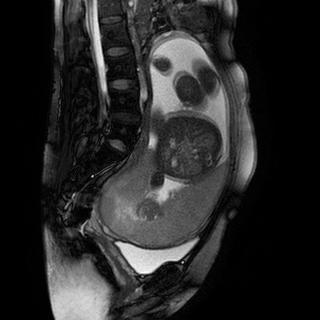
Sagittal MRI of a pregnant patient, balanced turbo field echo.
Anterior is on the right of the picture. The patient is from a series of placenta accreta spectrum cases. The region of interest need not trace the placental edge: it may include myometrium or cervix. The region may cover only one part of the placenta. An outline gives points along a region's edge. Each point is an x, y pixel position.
{"placenta accreta region of interest": "outline 150,150 132,155 102,184 92,217 83,224 88,236 167,247 189,238 207,219 222,190 229,160 211,175 175,193 163,207 146,196 154,170"}
The region takes up about 8% of the picture's area.